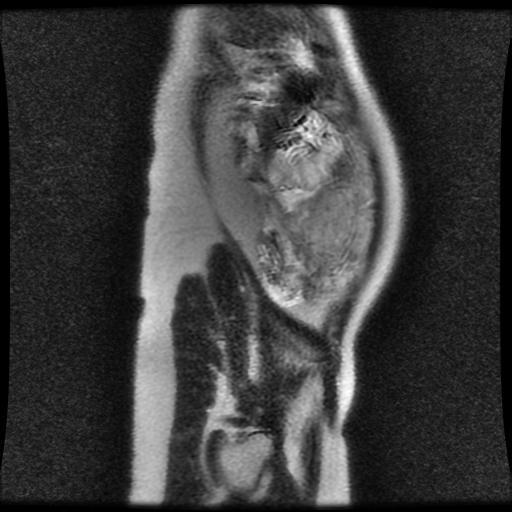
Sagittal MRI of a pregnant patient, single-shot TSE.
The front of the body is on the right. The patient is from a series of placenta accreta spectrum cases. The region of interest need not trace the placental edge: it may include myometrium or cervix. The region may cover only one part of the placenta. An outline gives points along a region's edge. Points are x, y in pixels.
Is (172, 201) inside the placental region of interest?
No, it is outside.
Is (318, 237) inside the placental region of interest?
Yes.
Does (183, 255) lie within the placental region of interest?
No.
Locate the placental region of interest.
Placental region of interest: outline 346,154 322,195 297,214 289,215 269,201 263,206 269,239 291,256 303,282 326,278 341,261 361,220 358,166.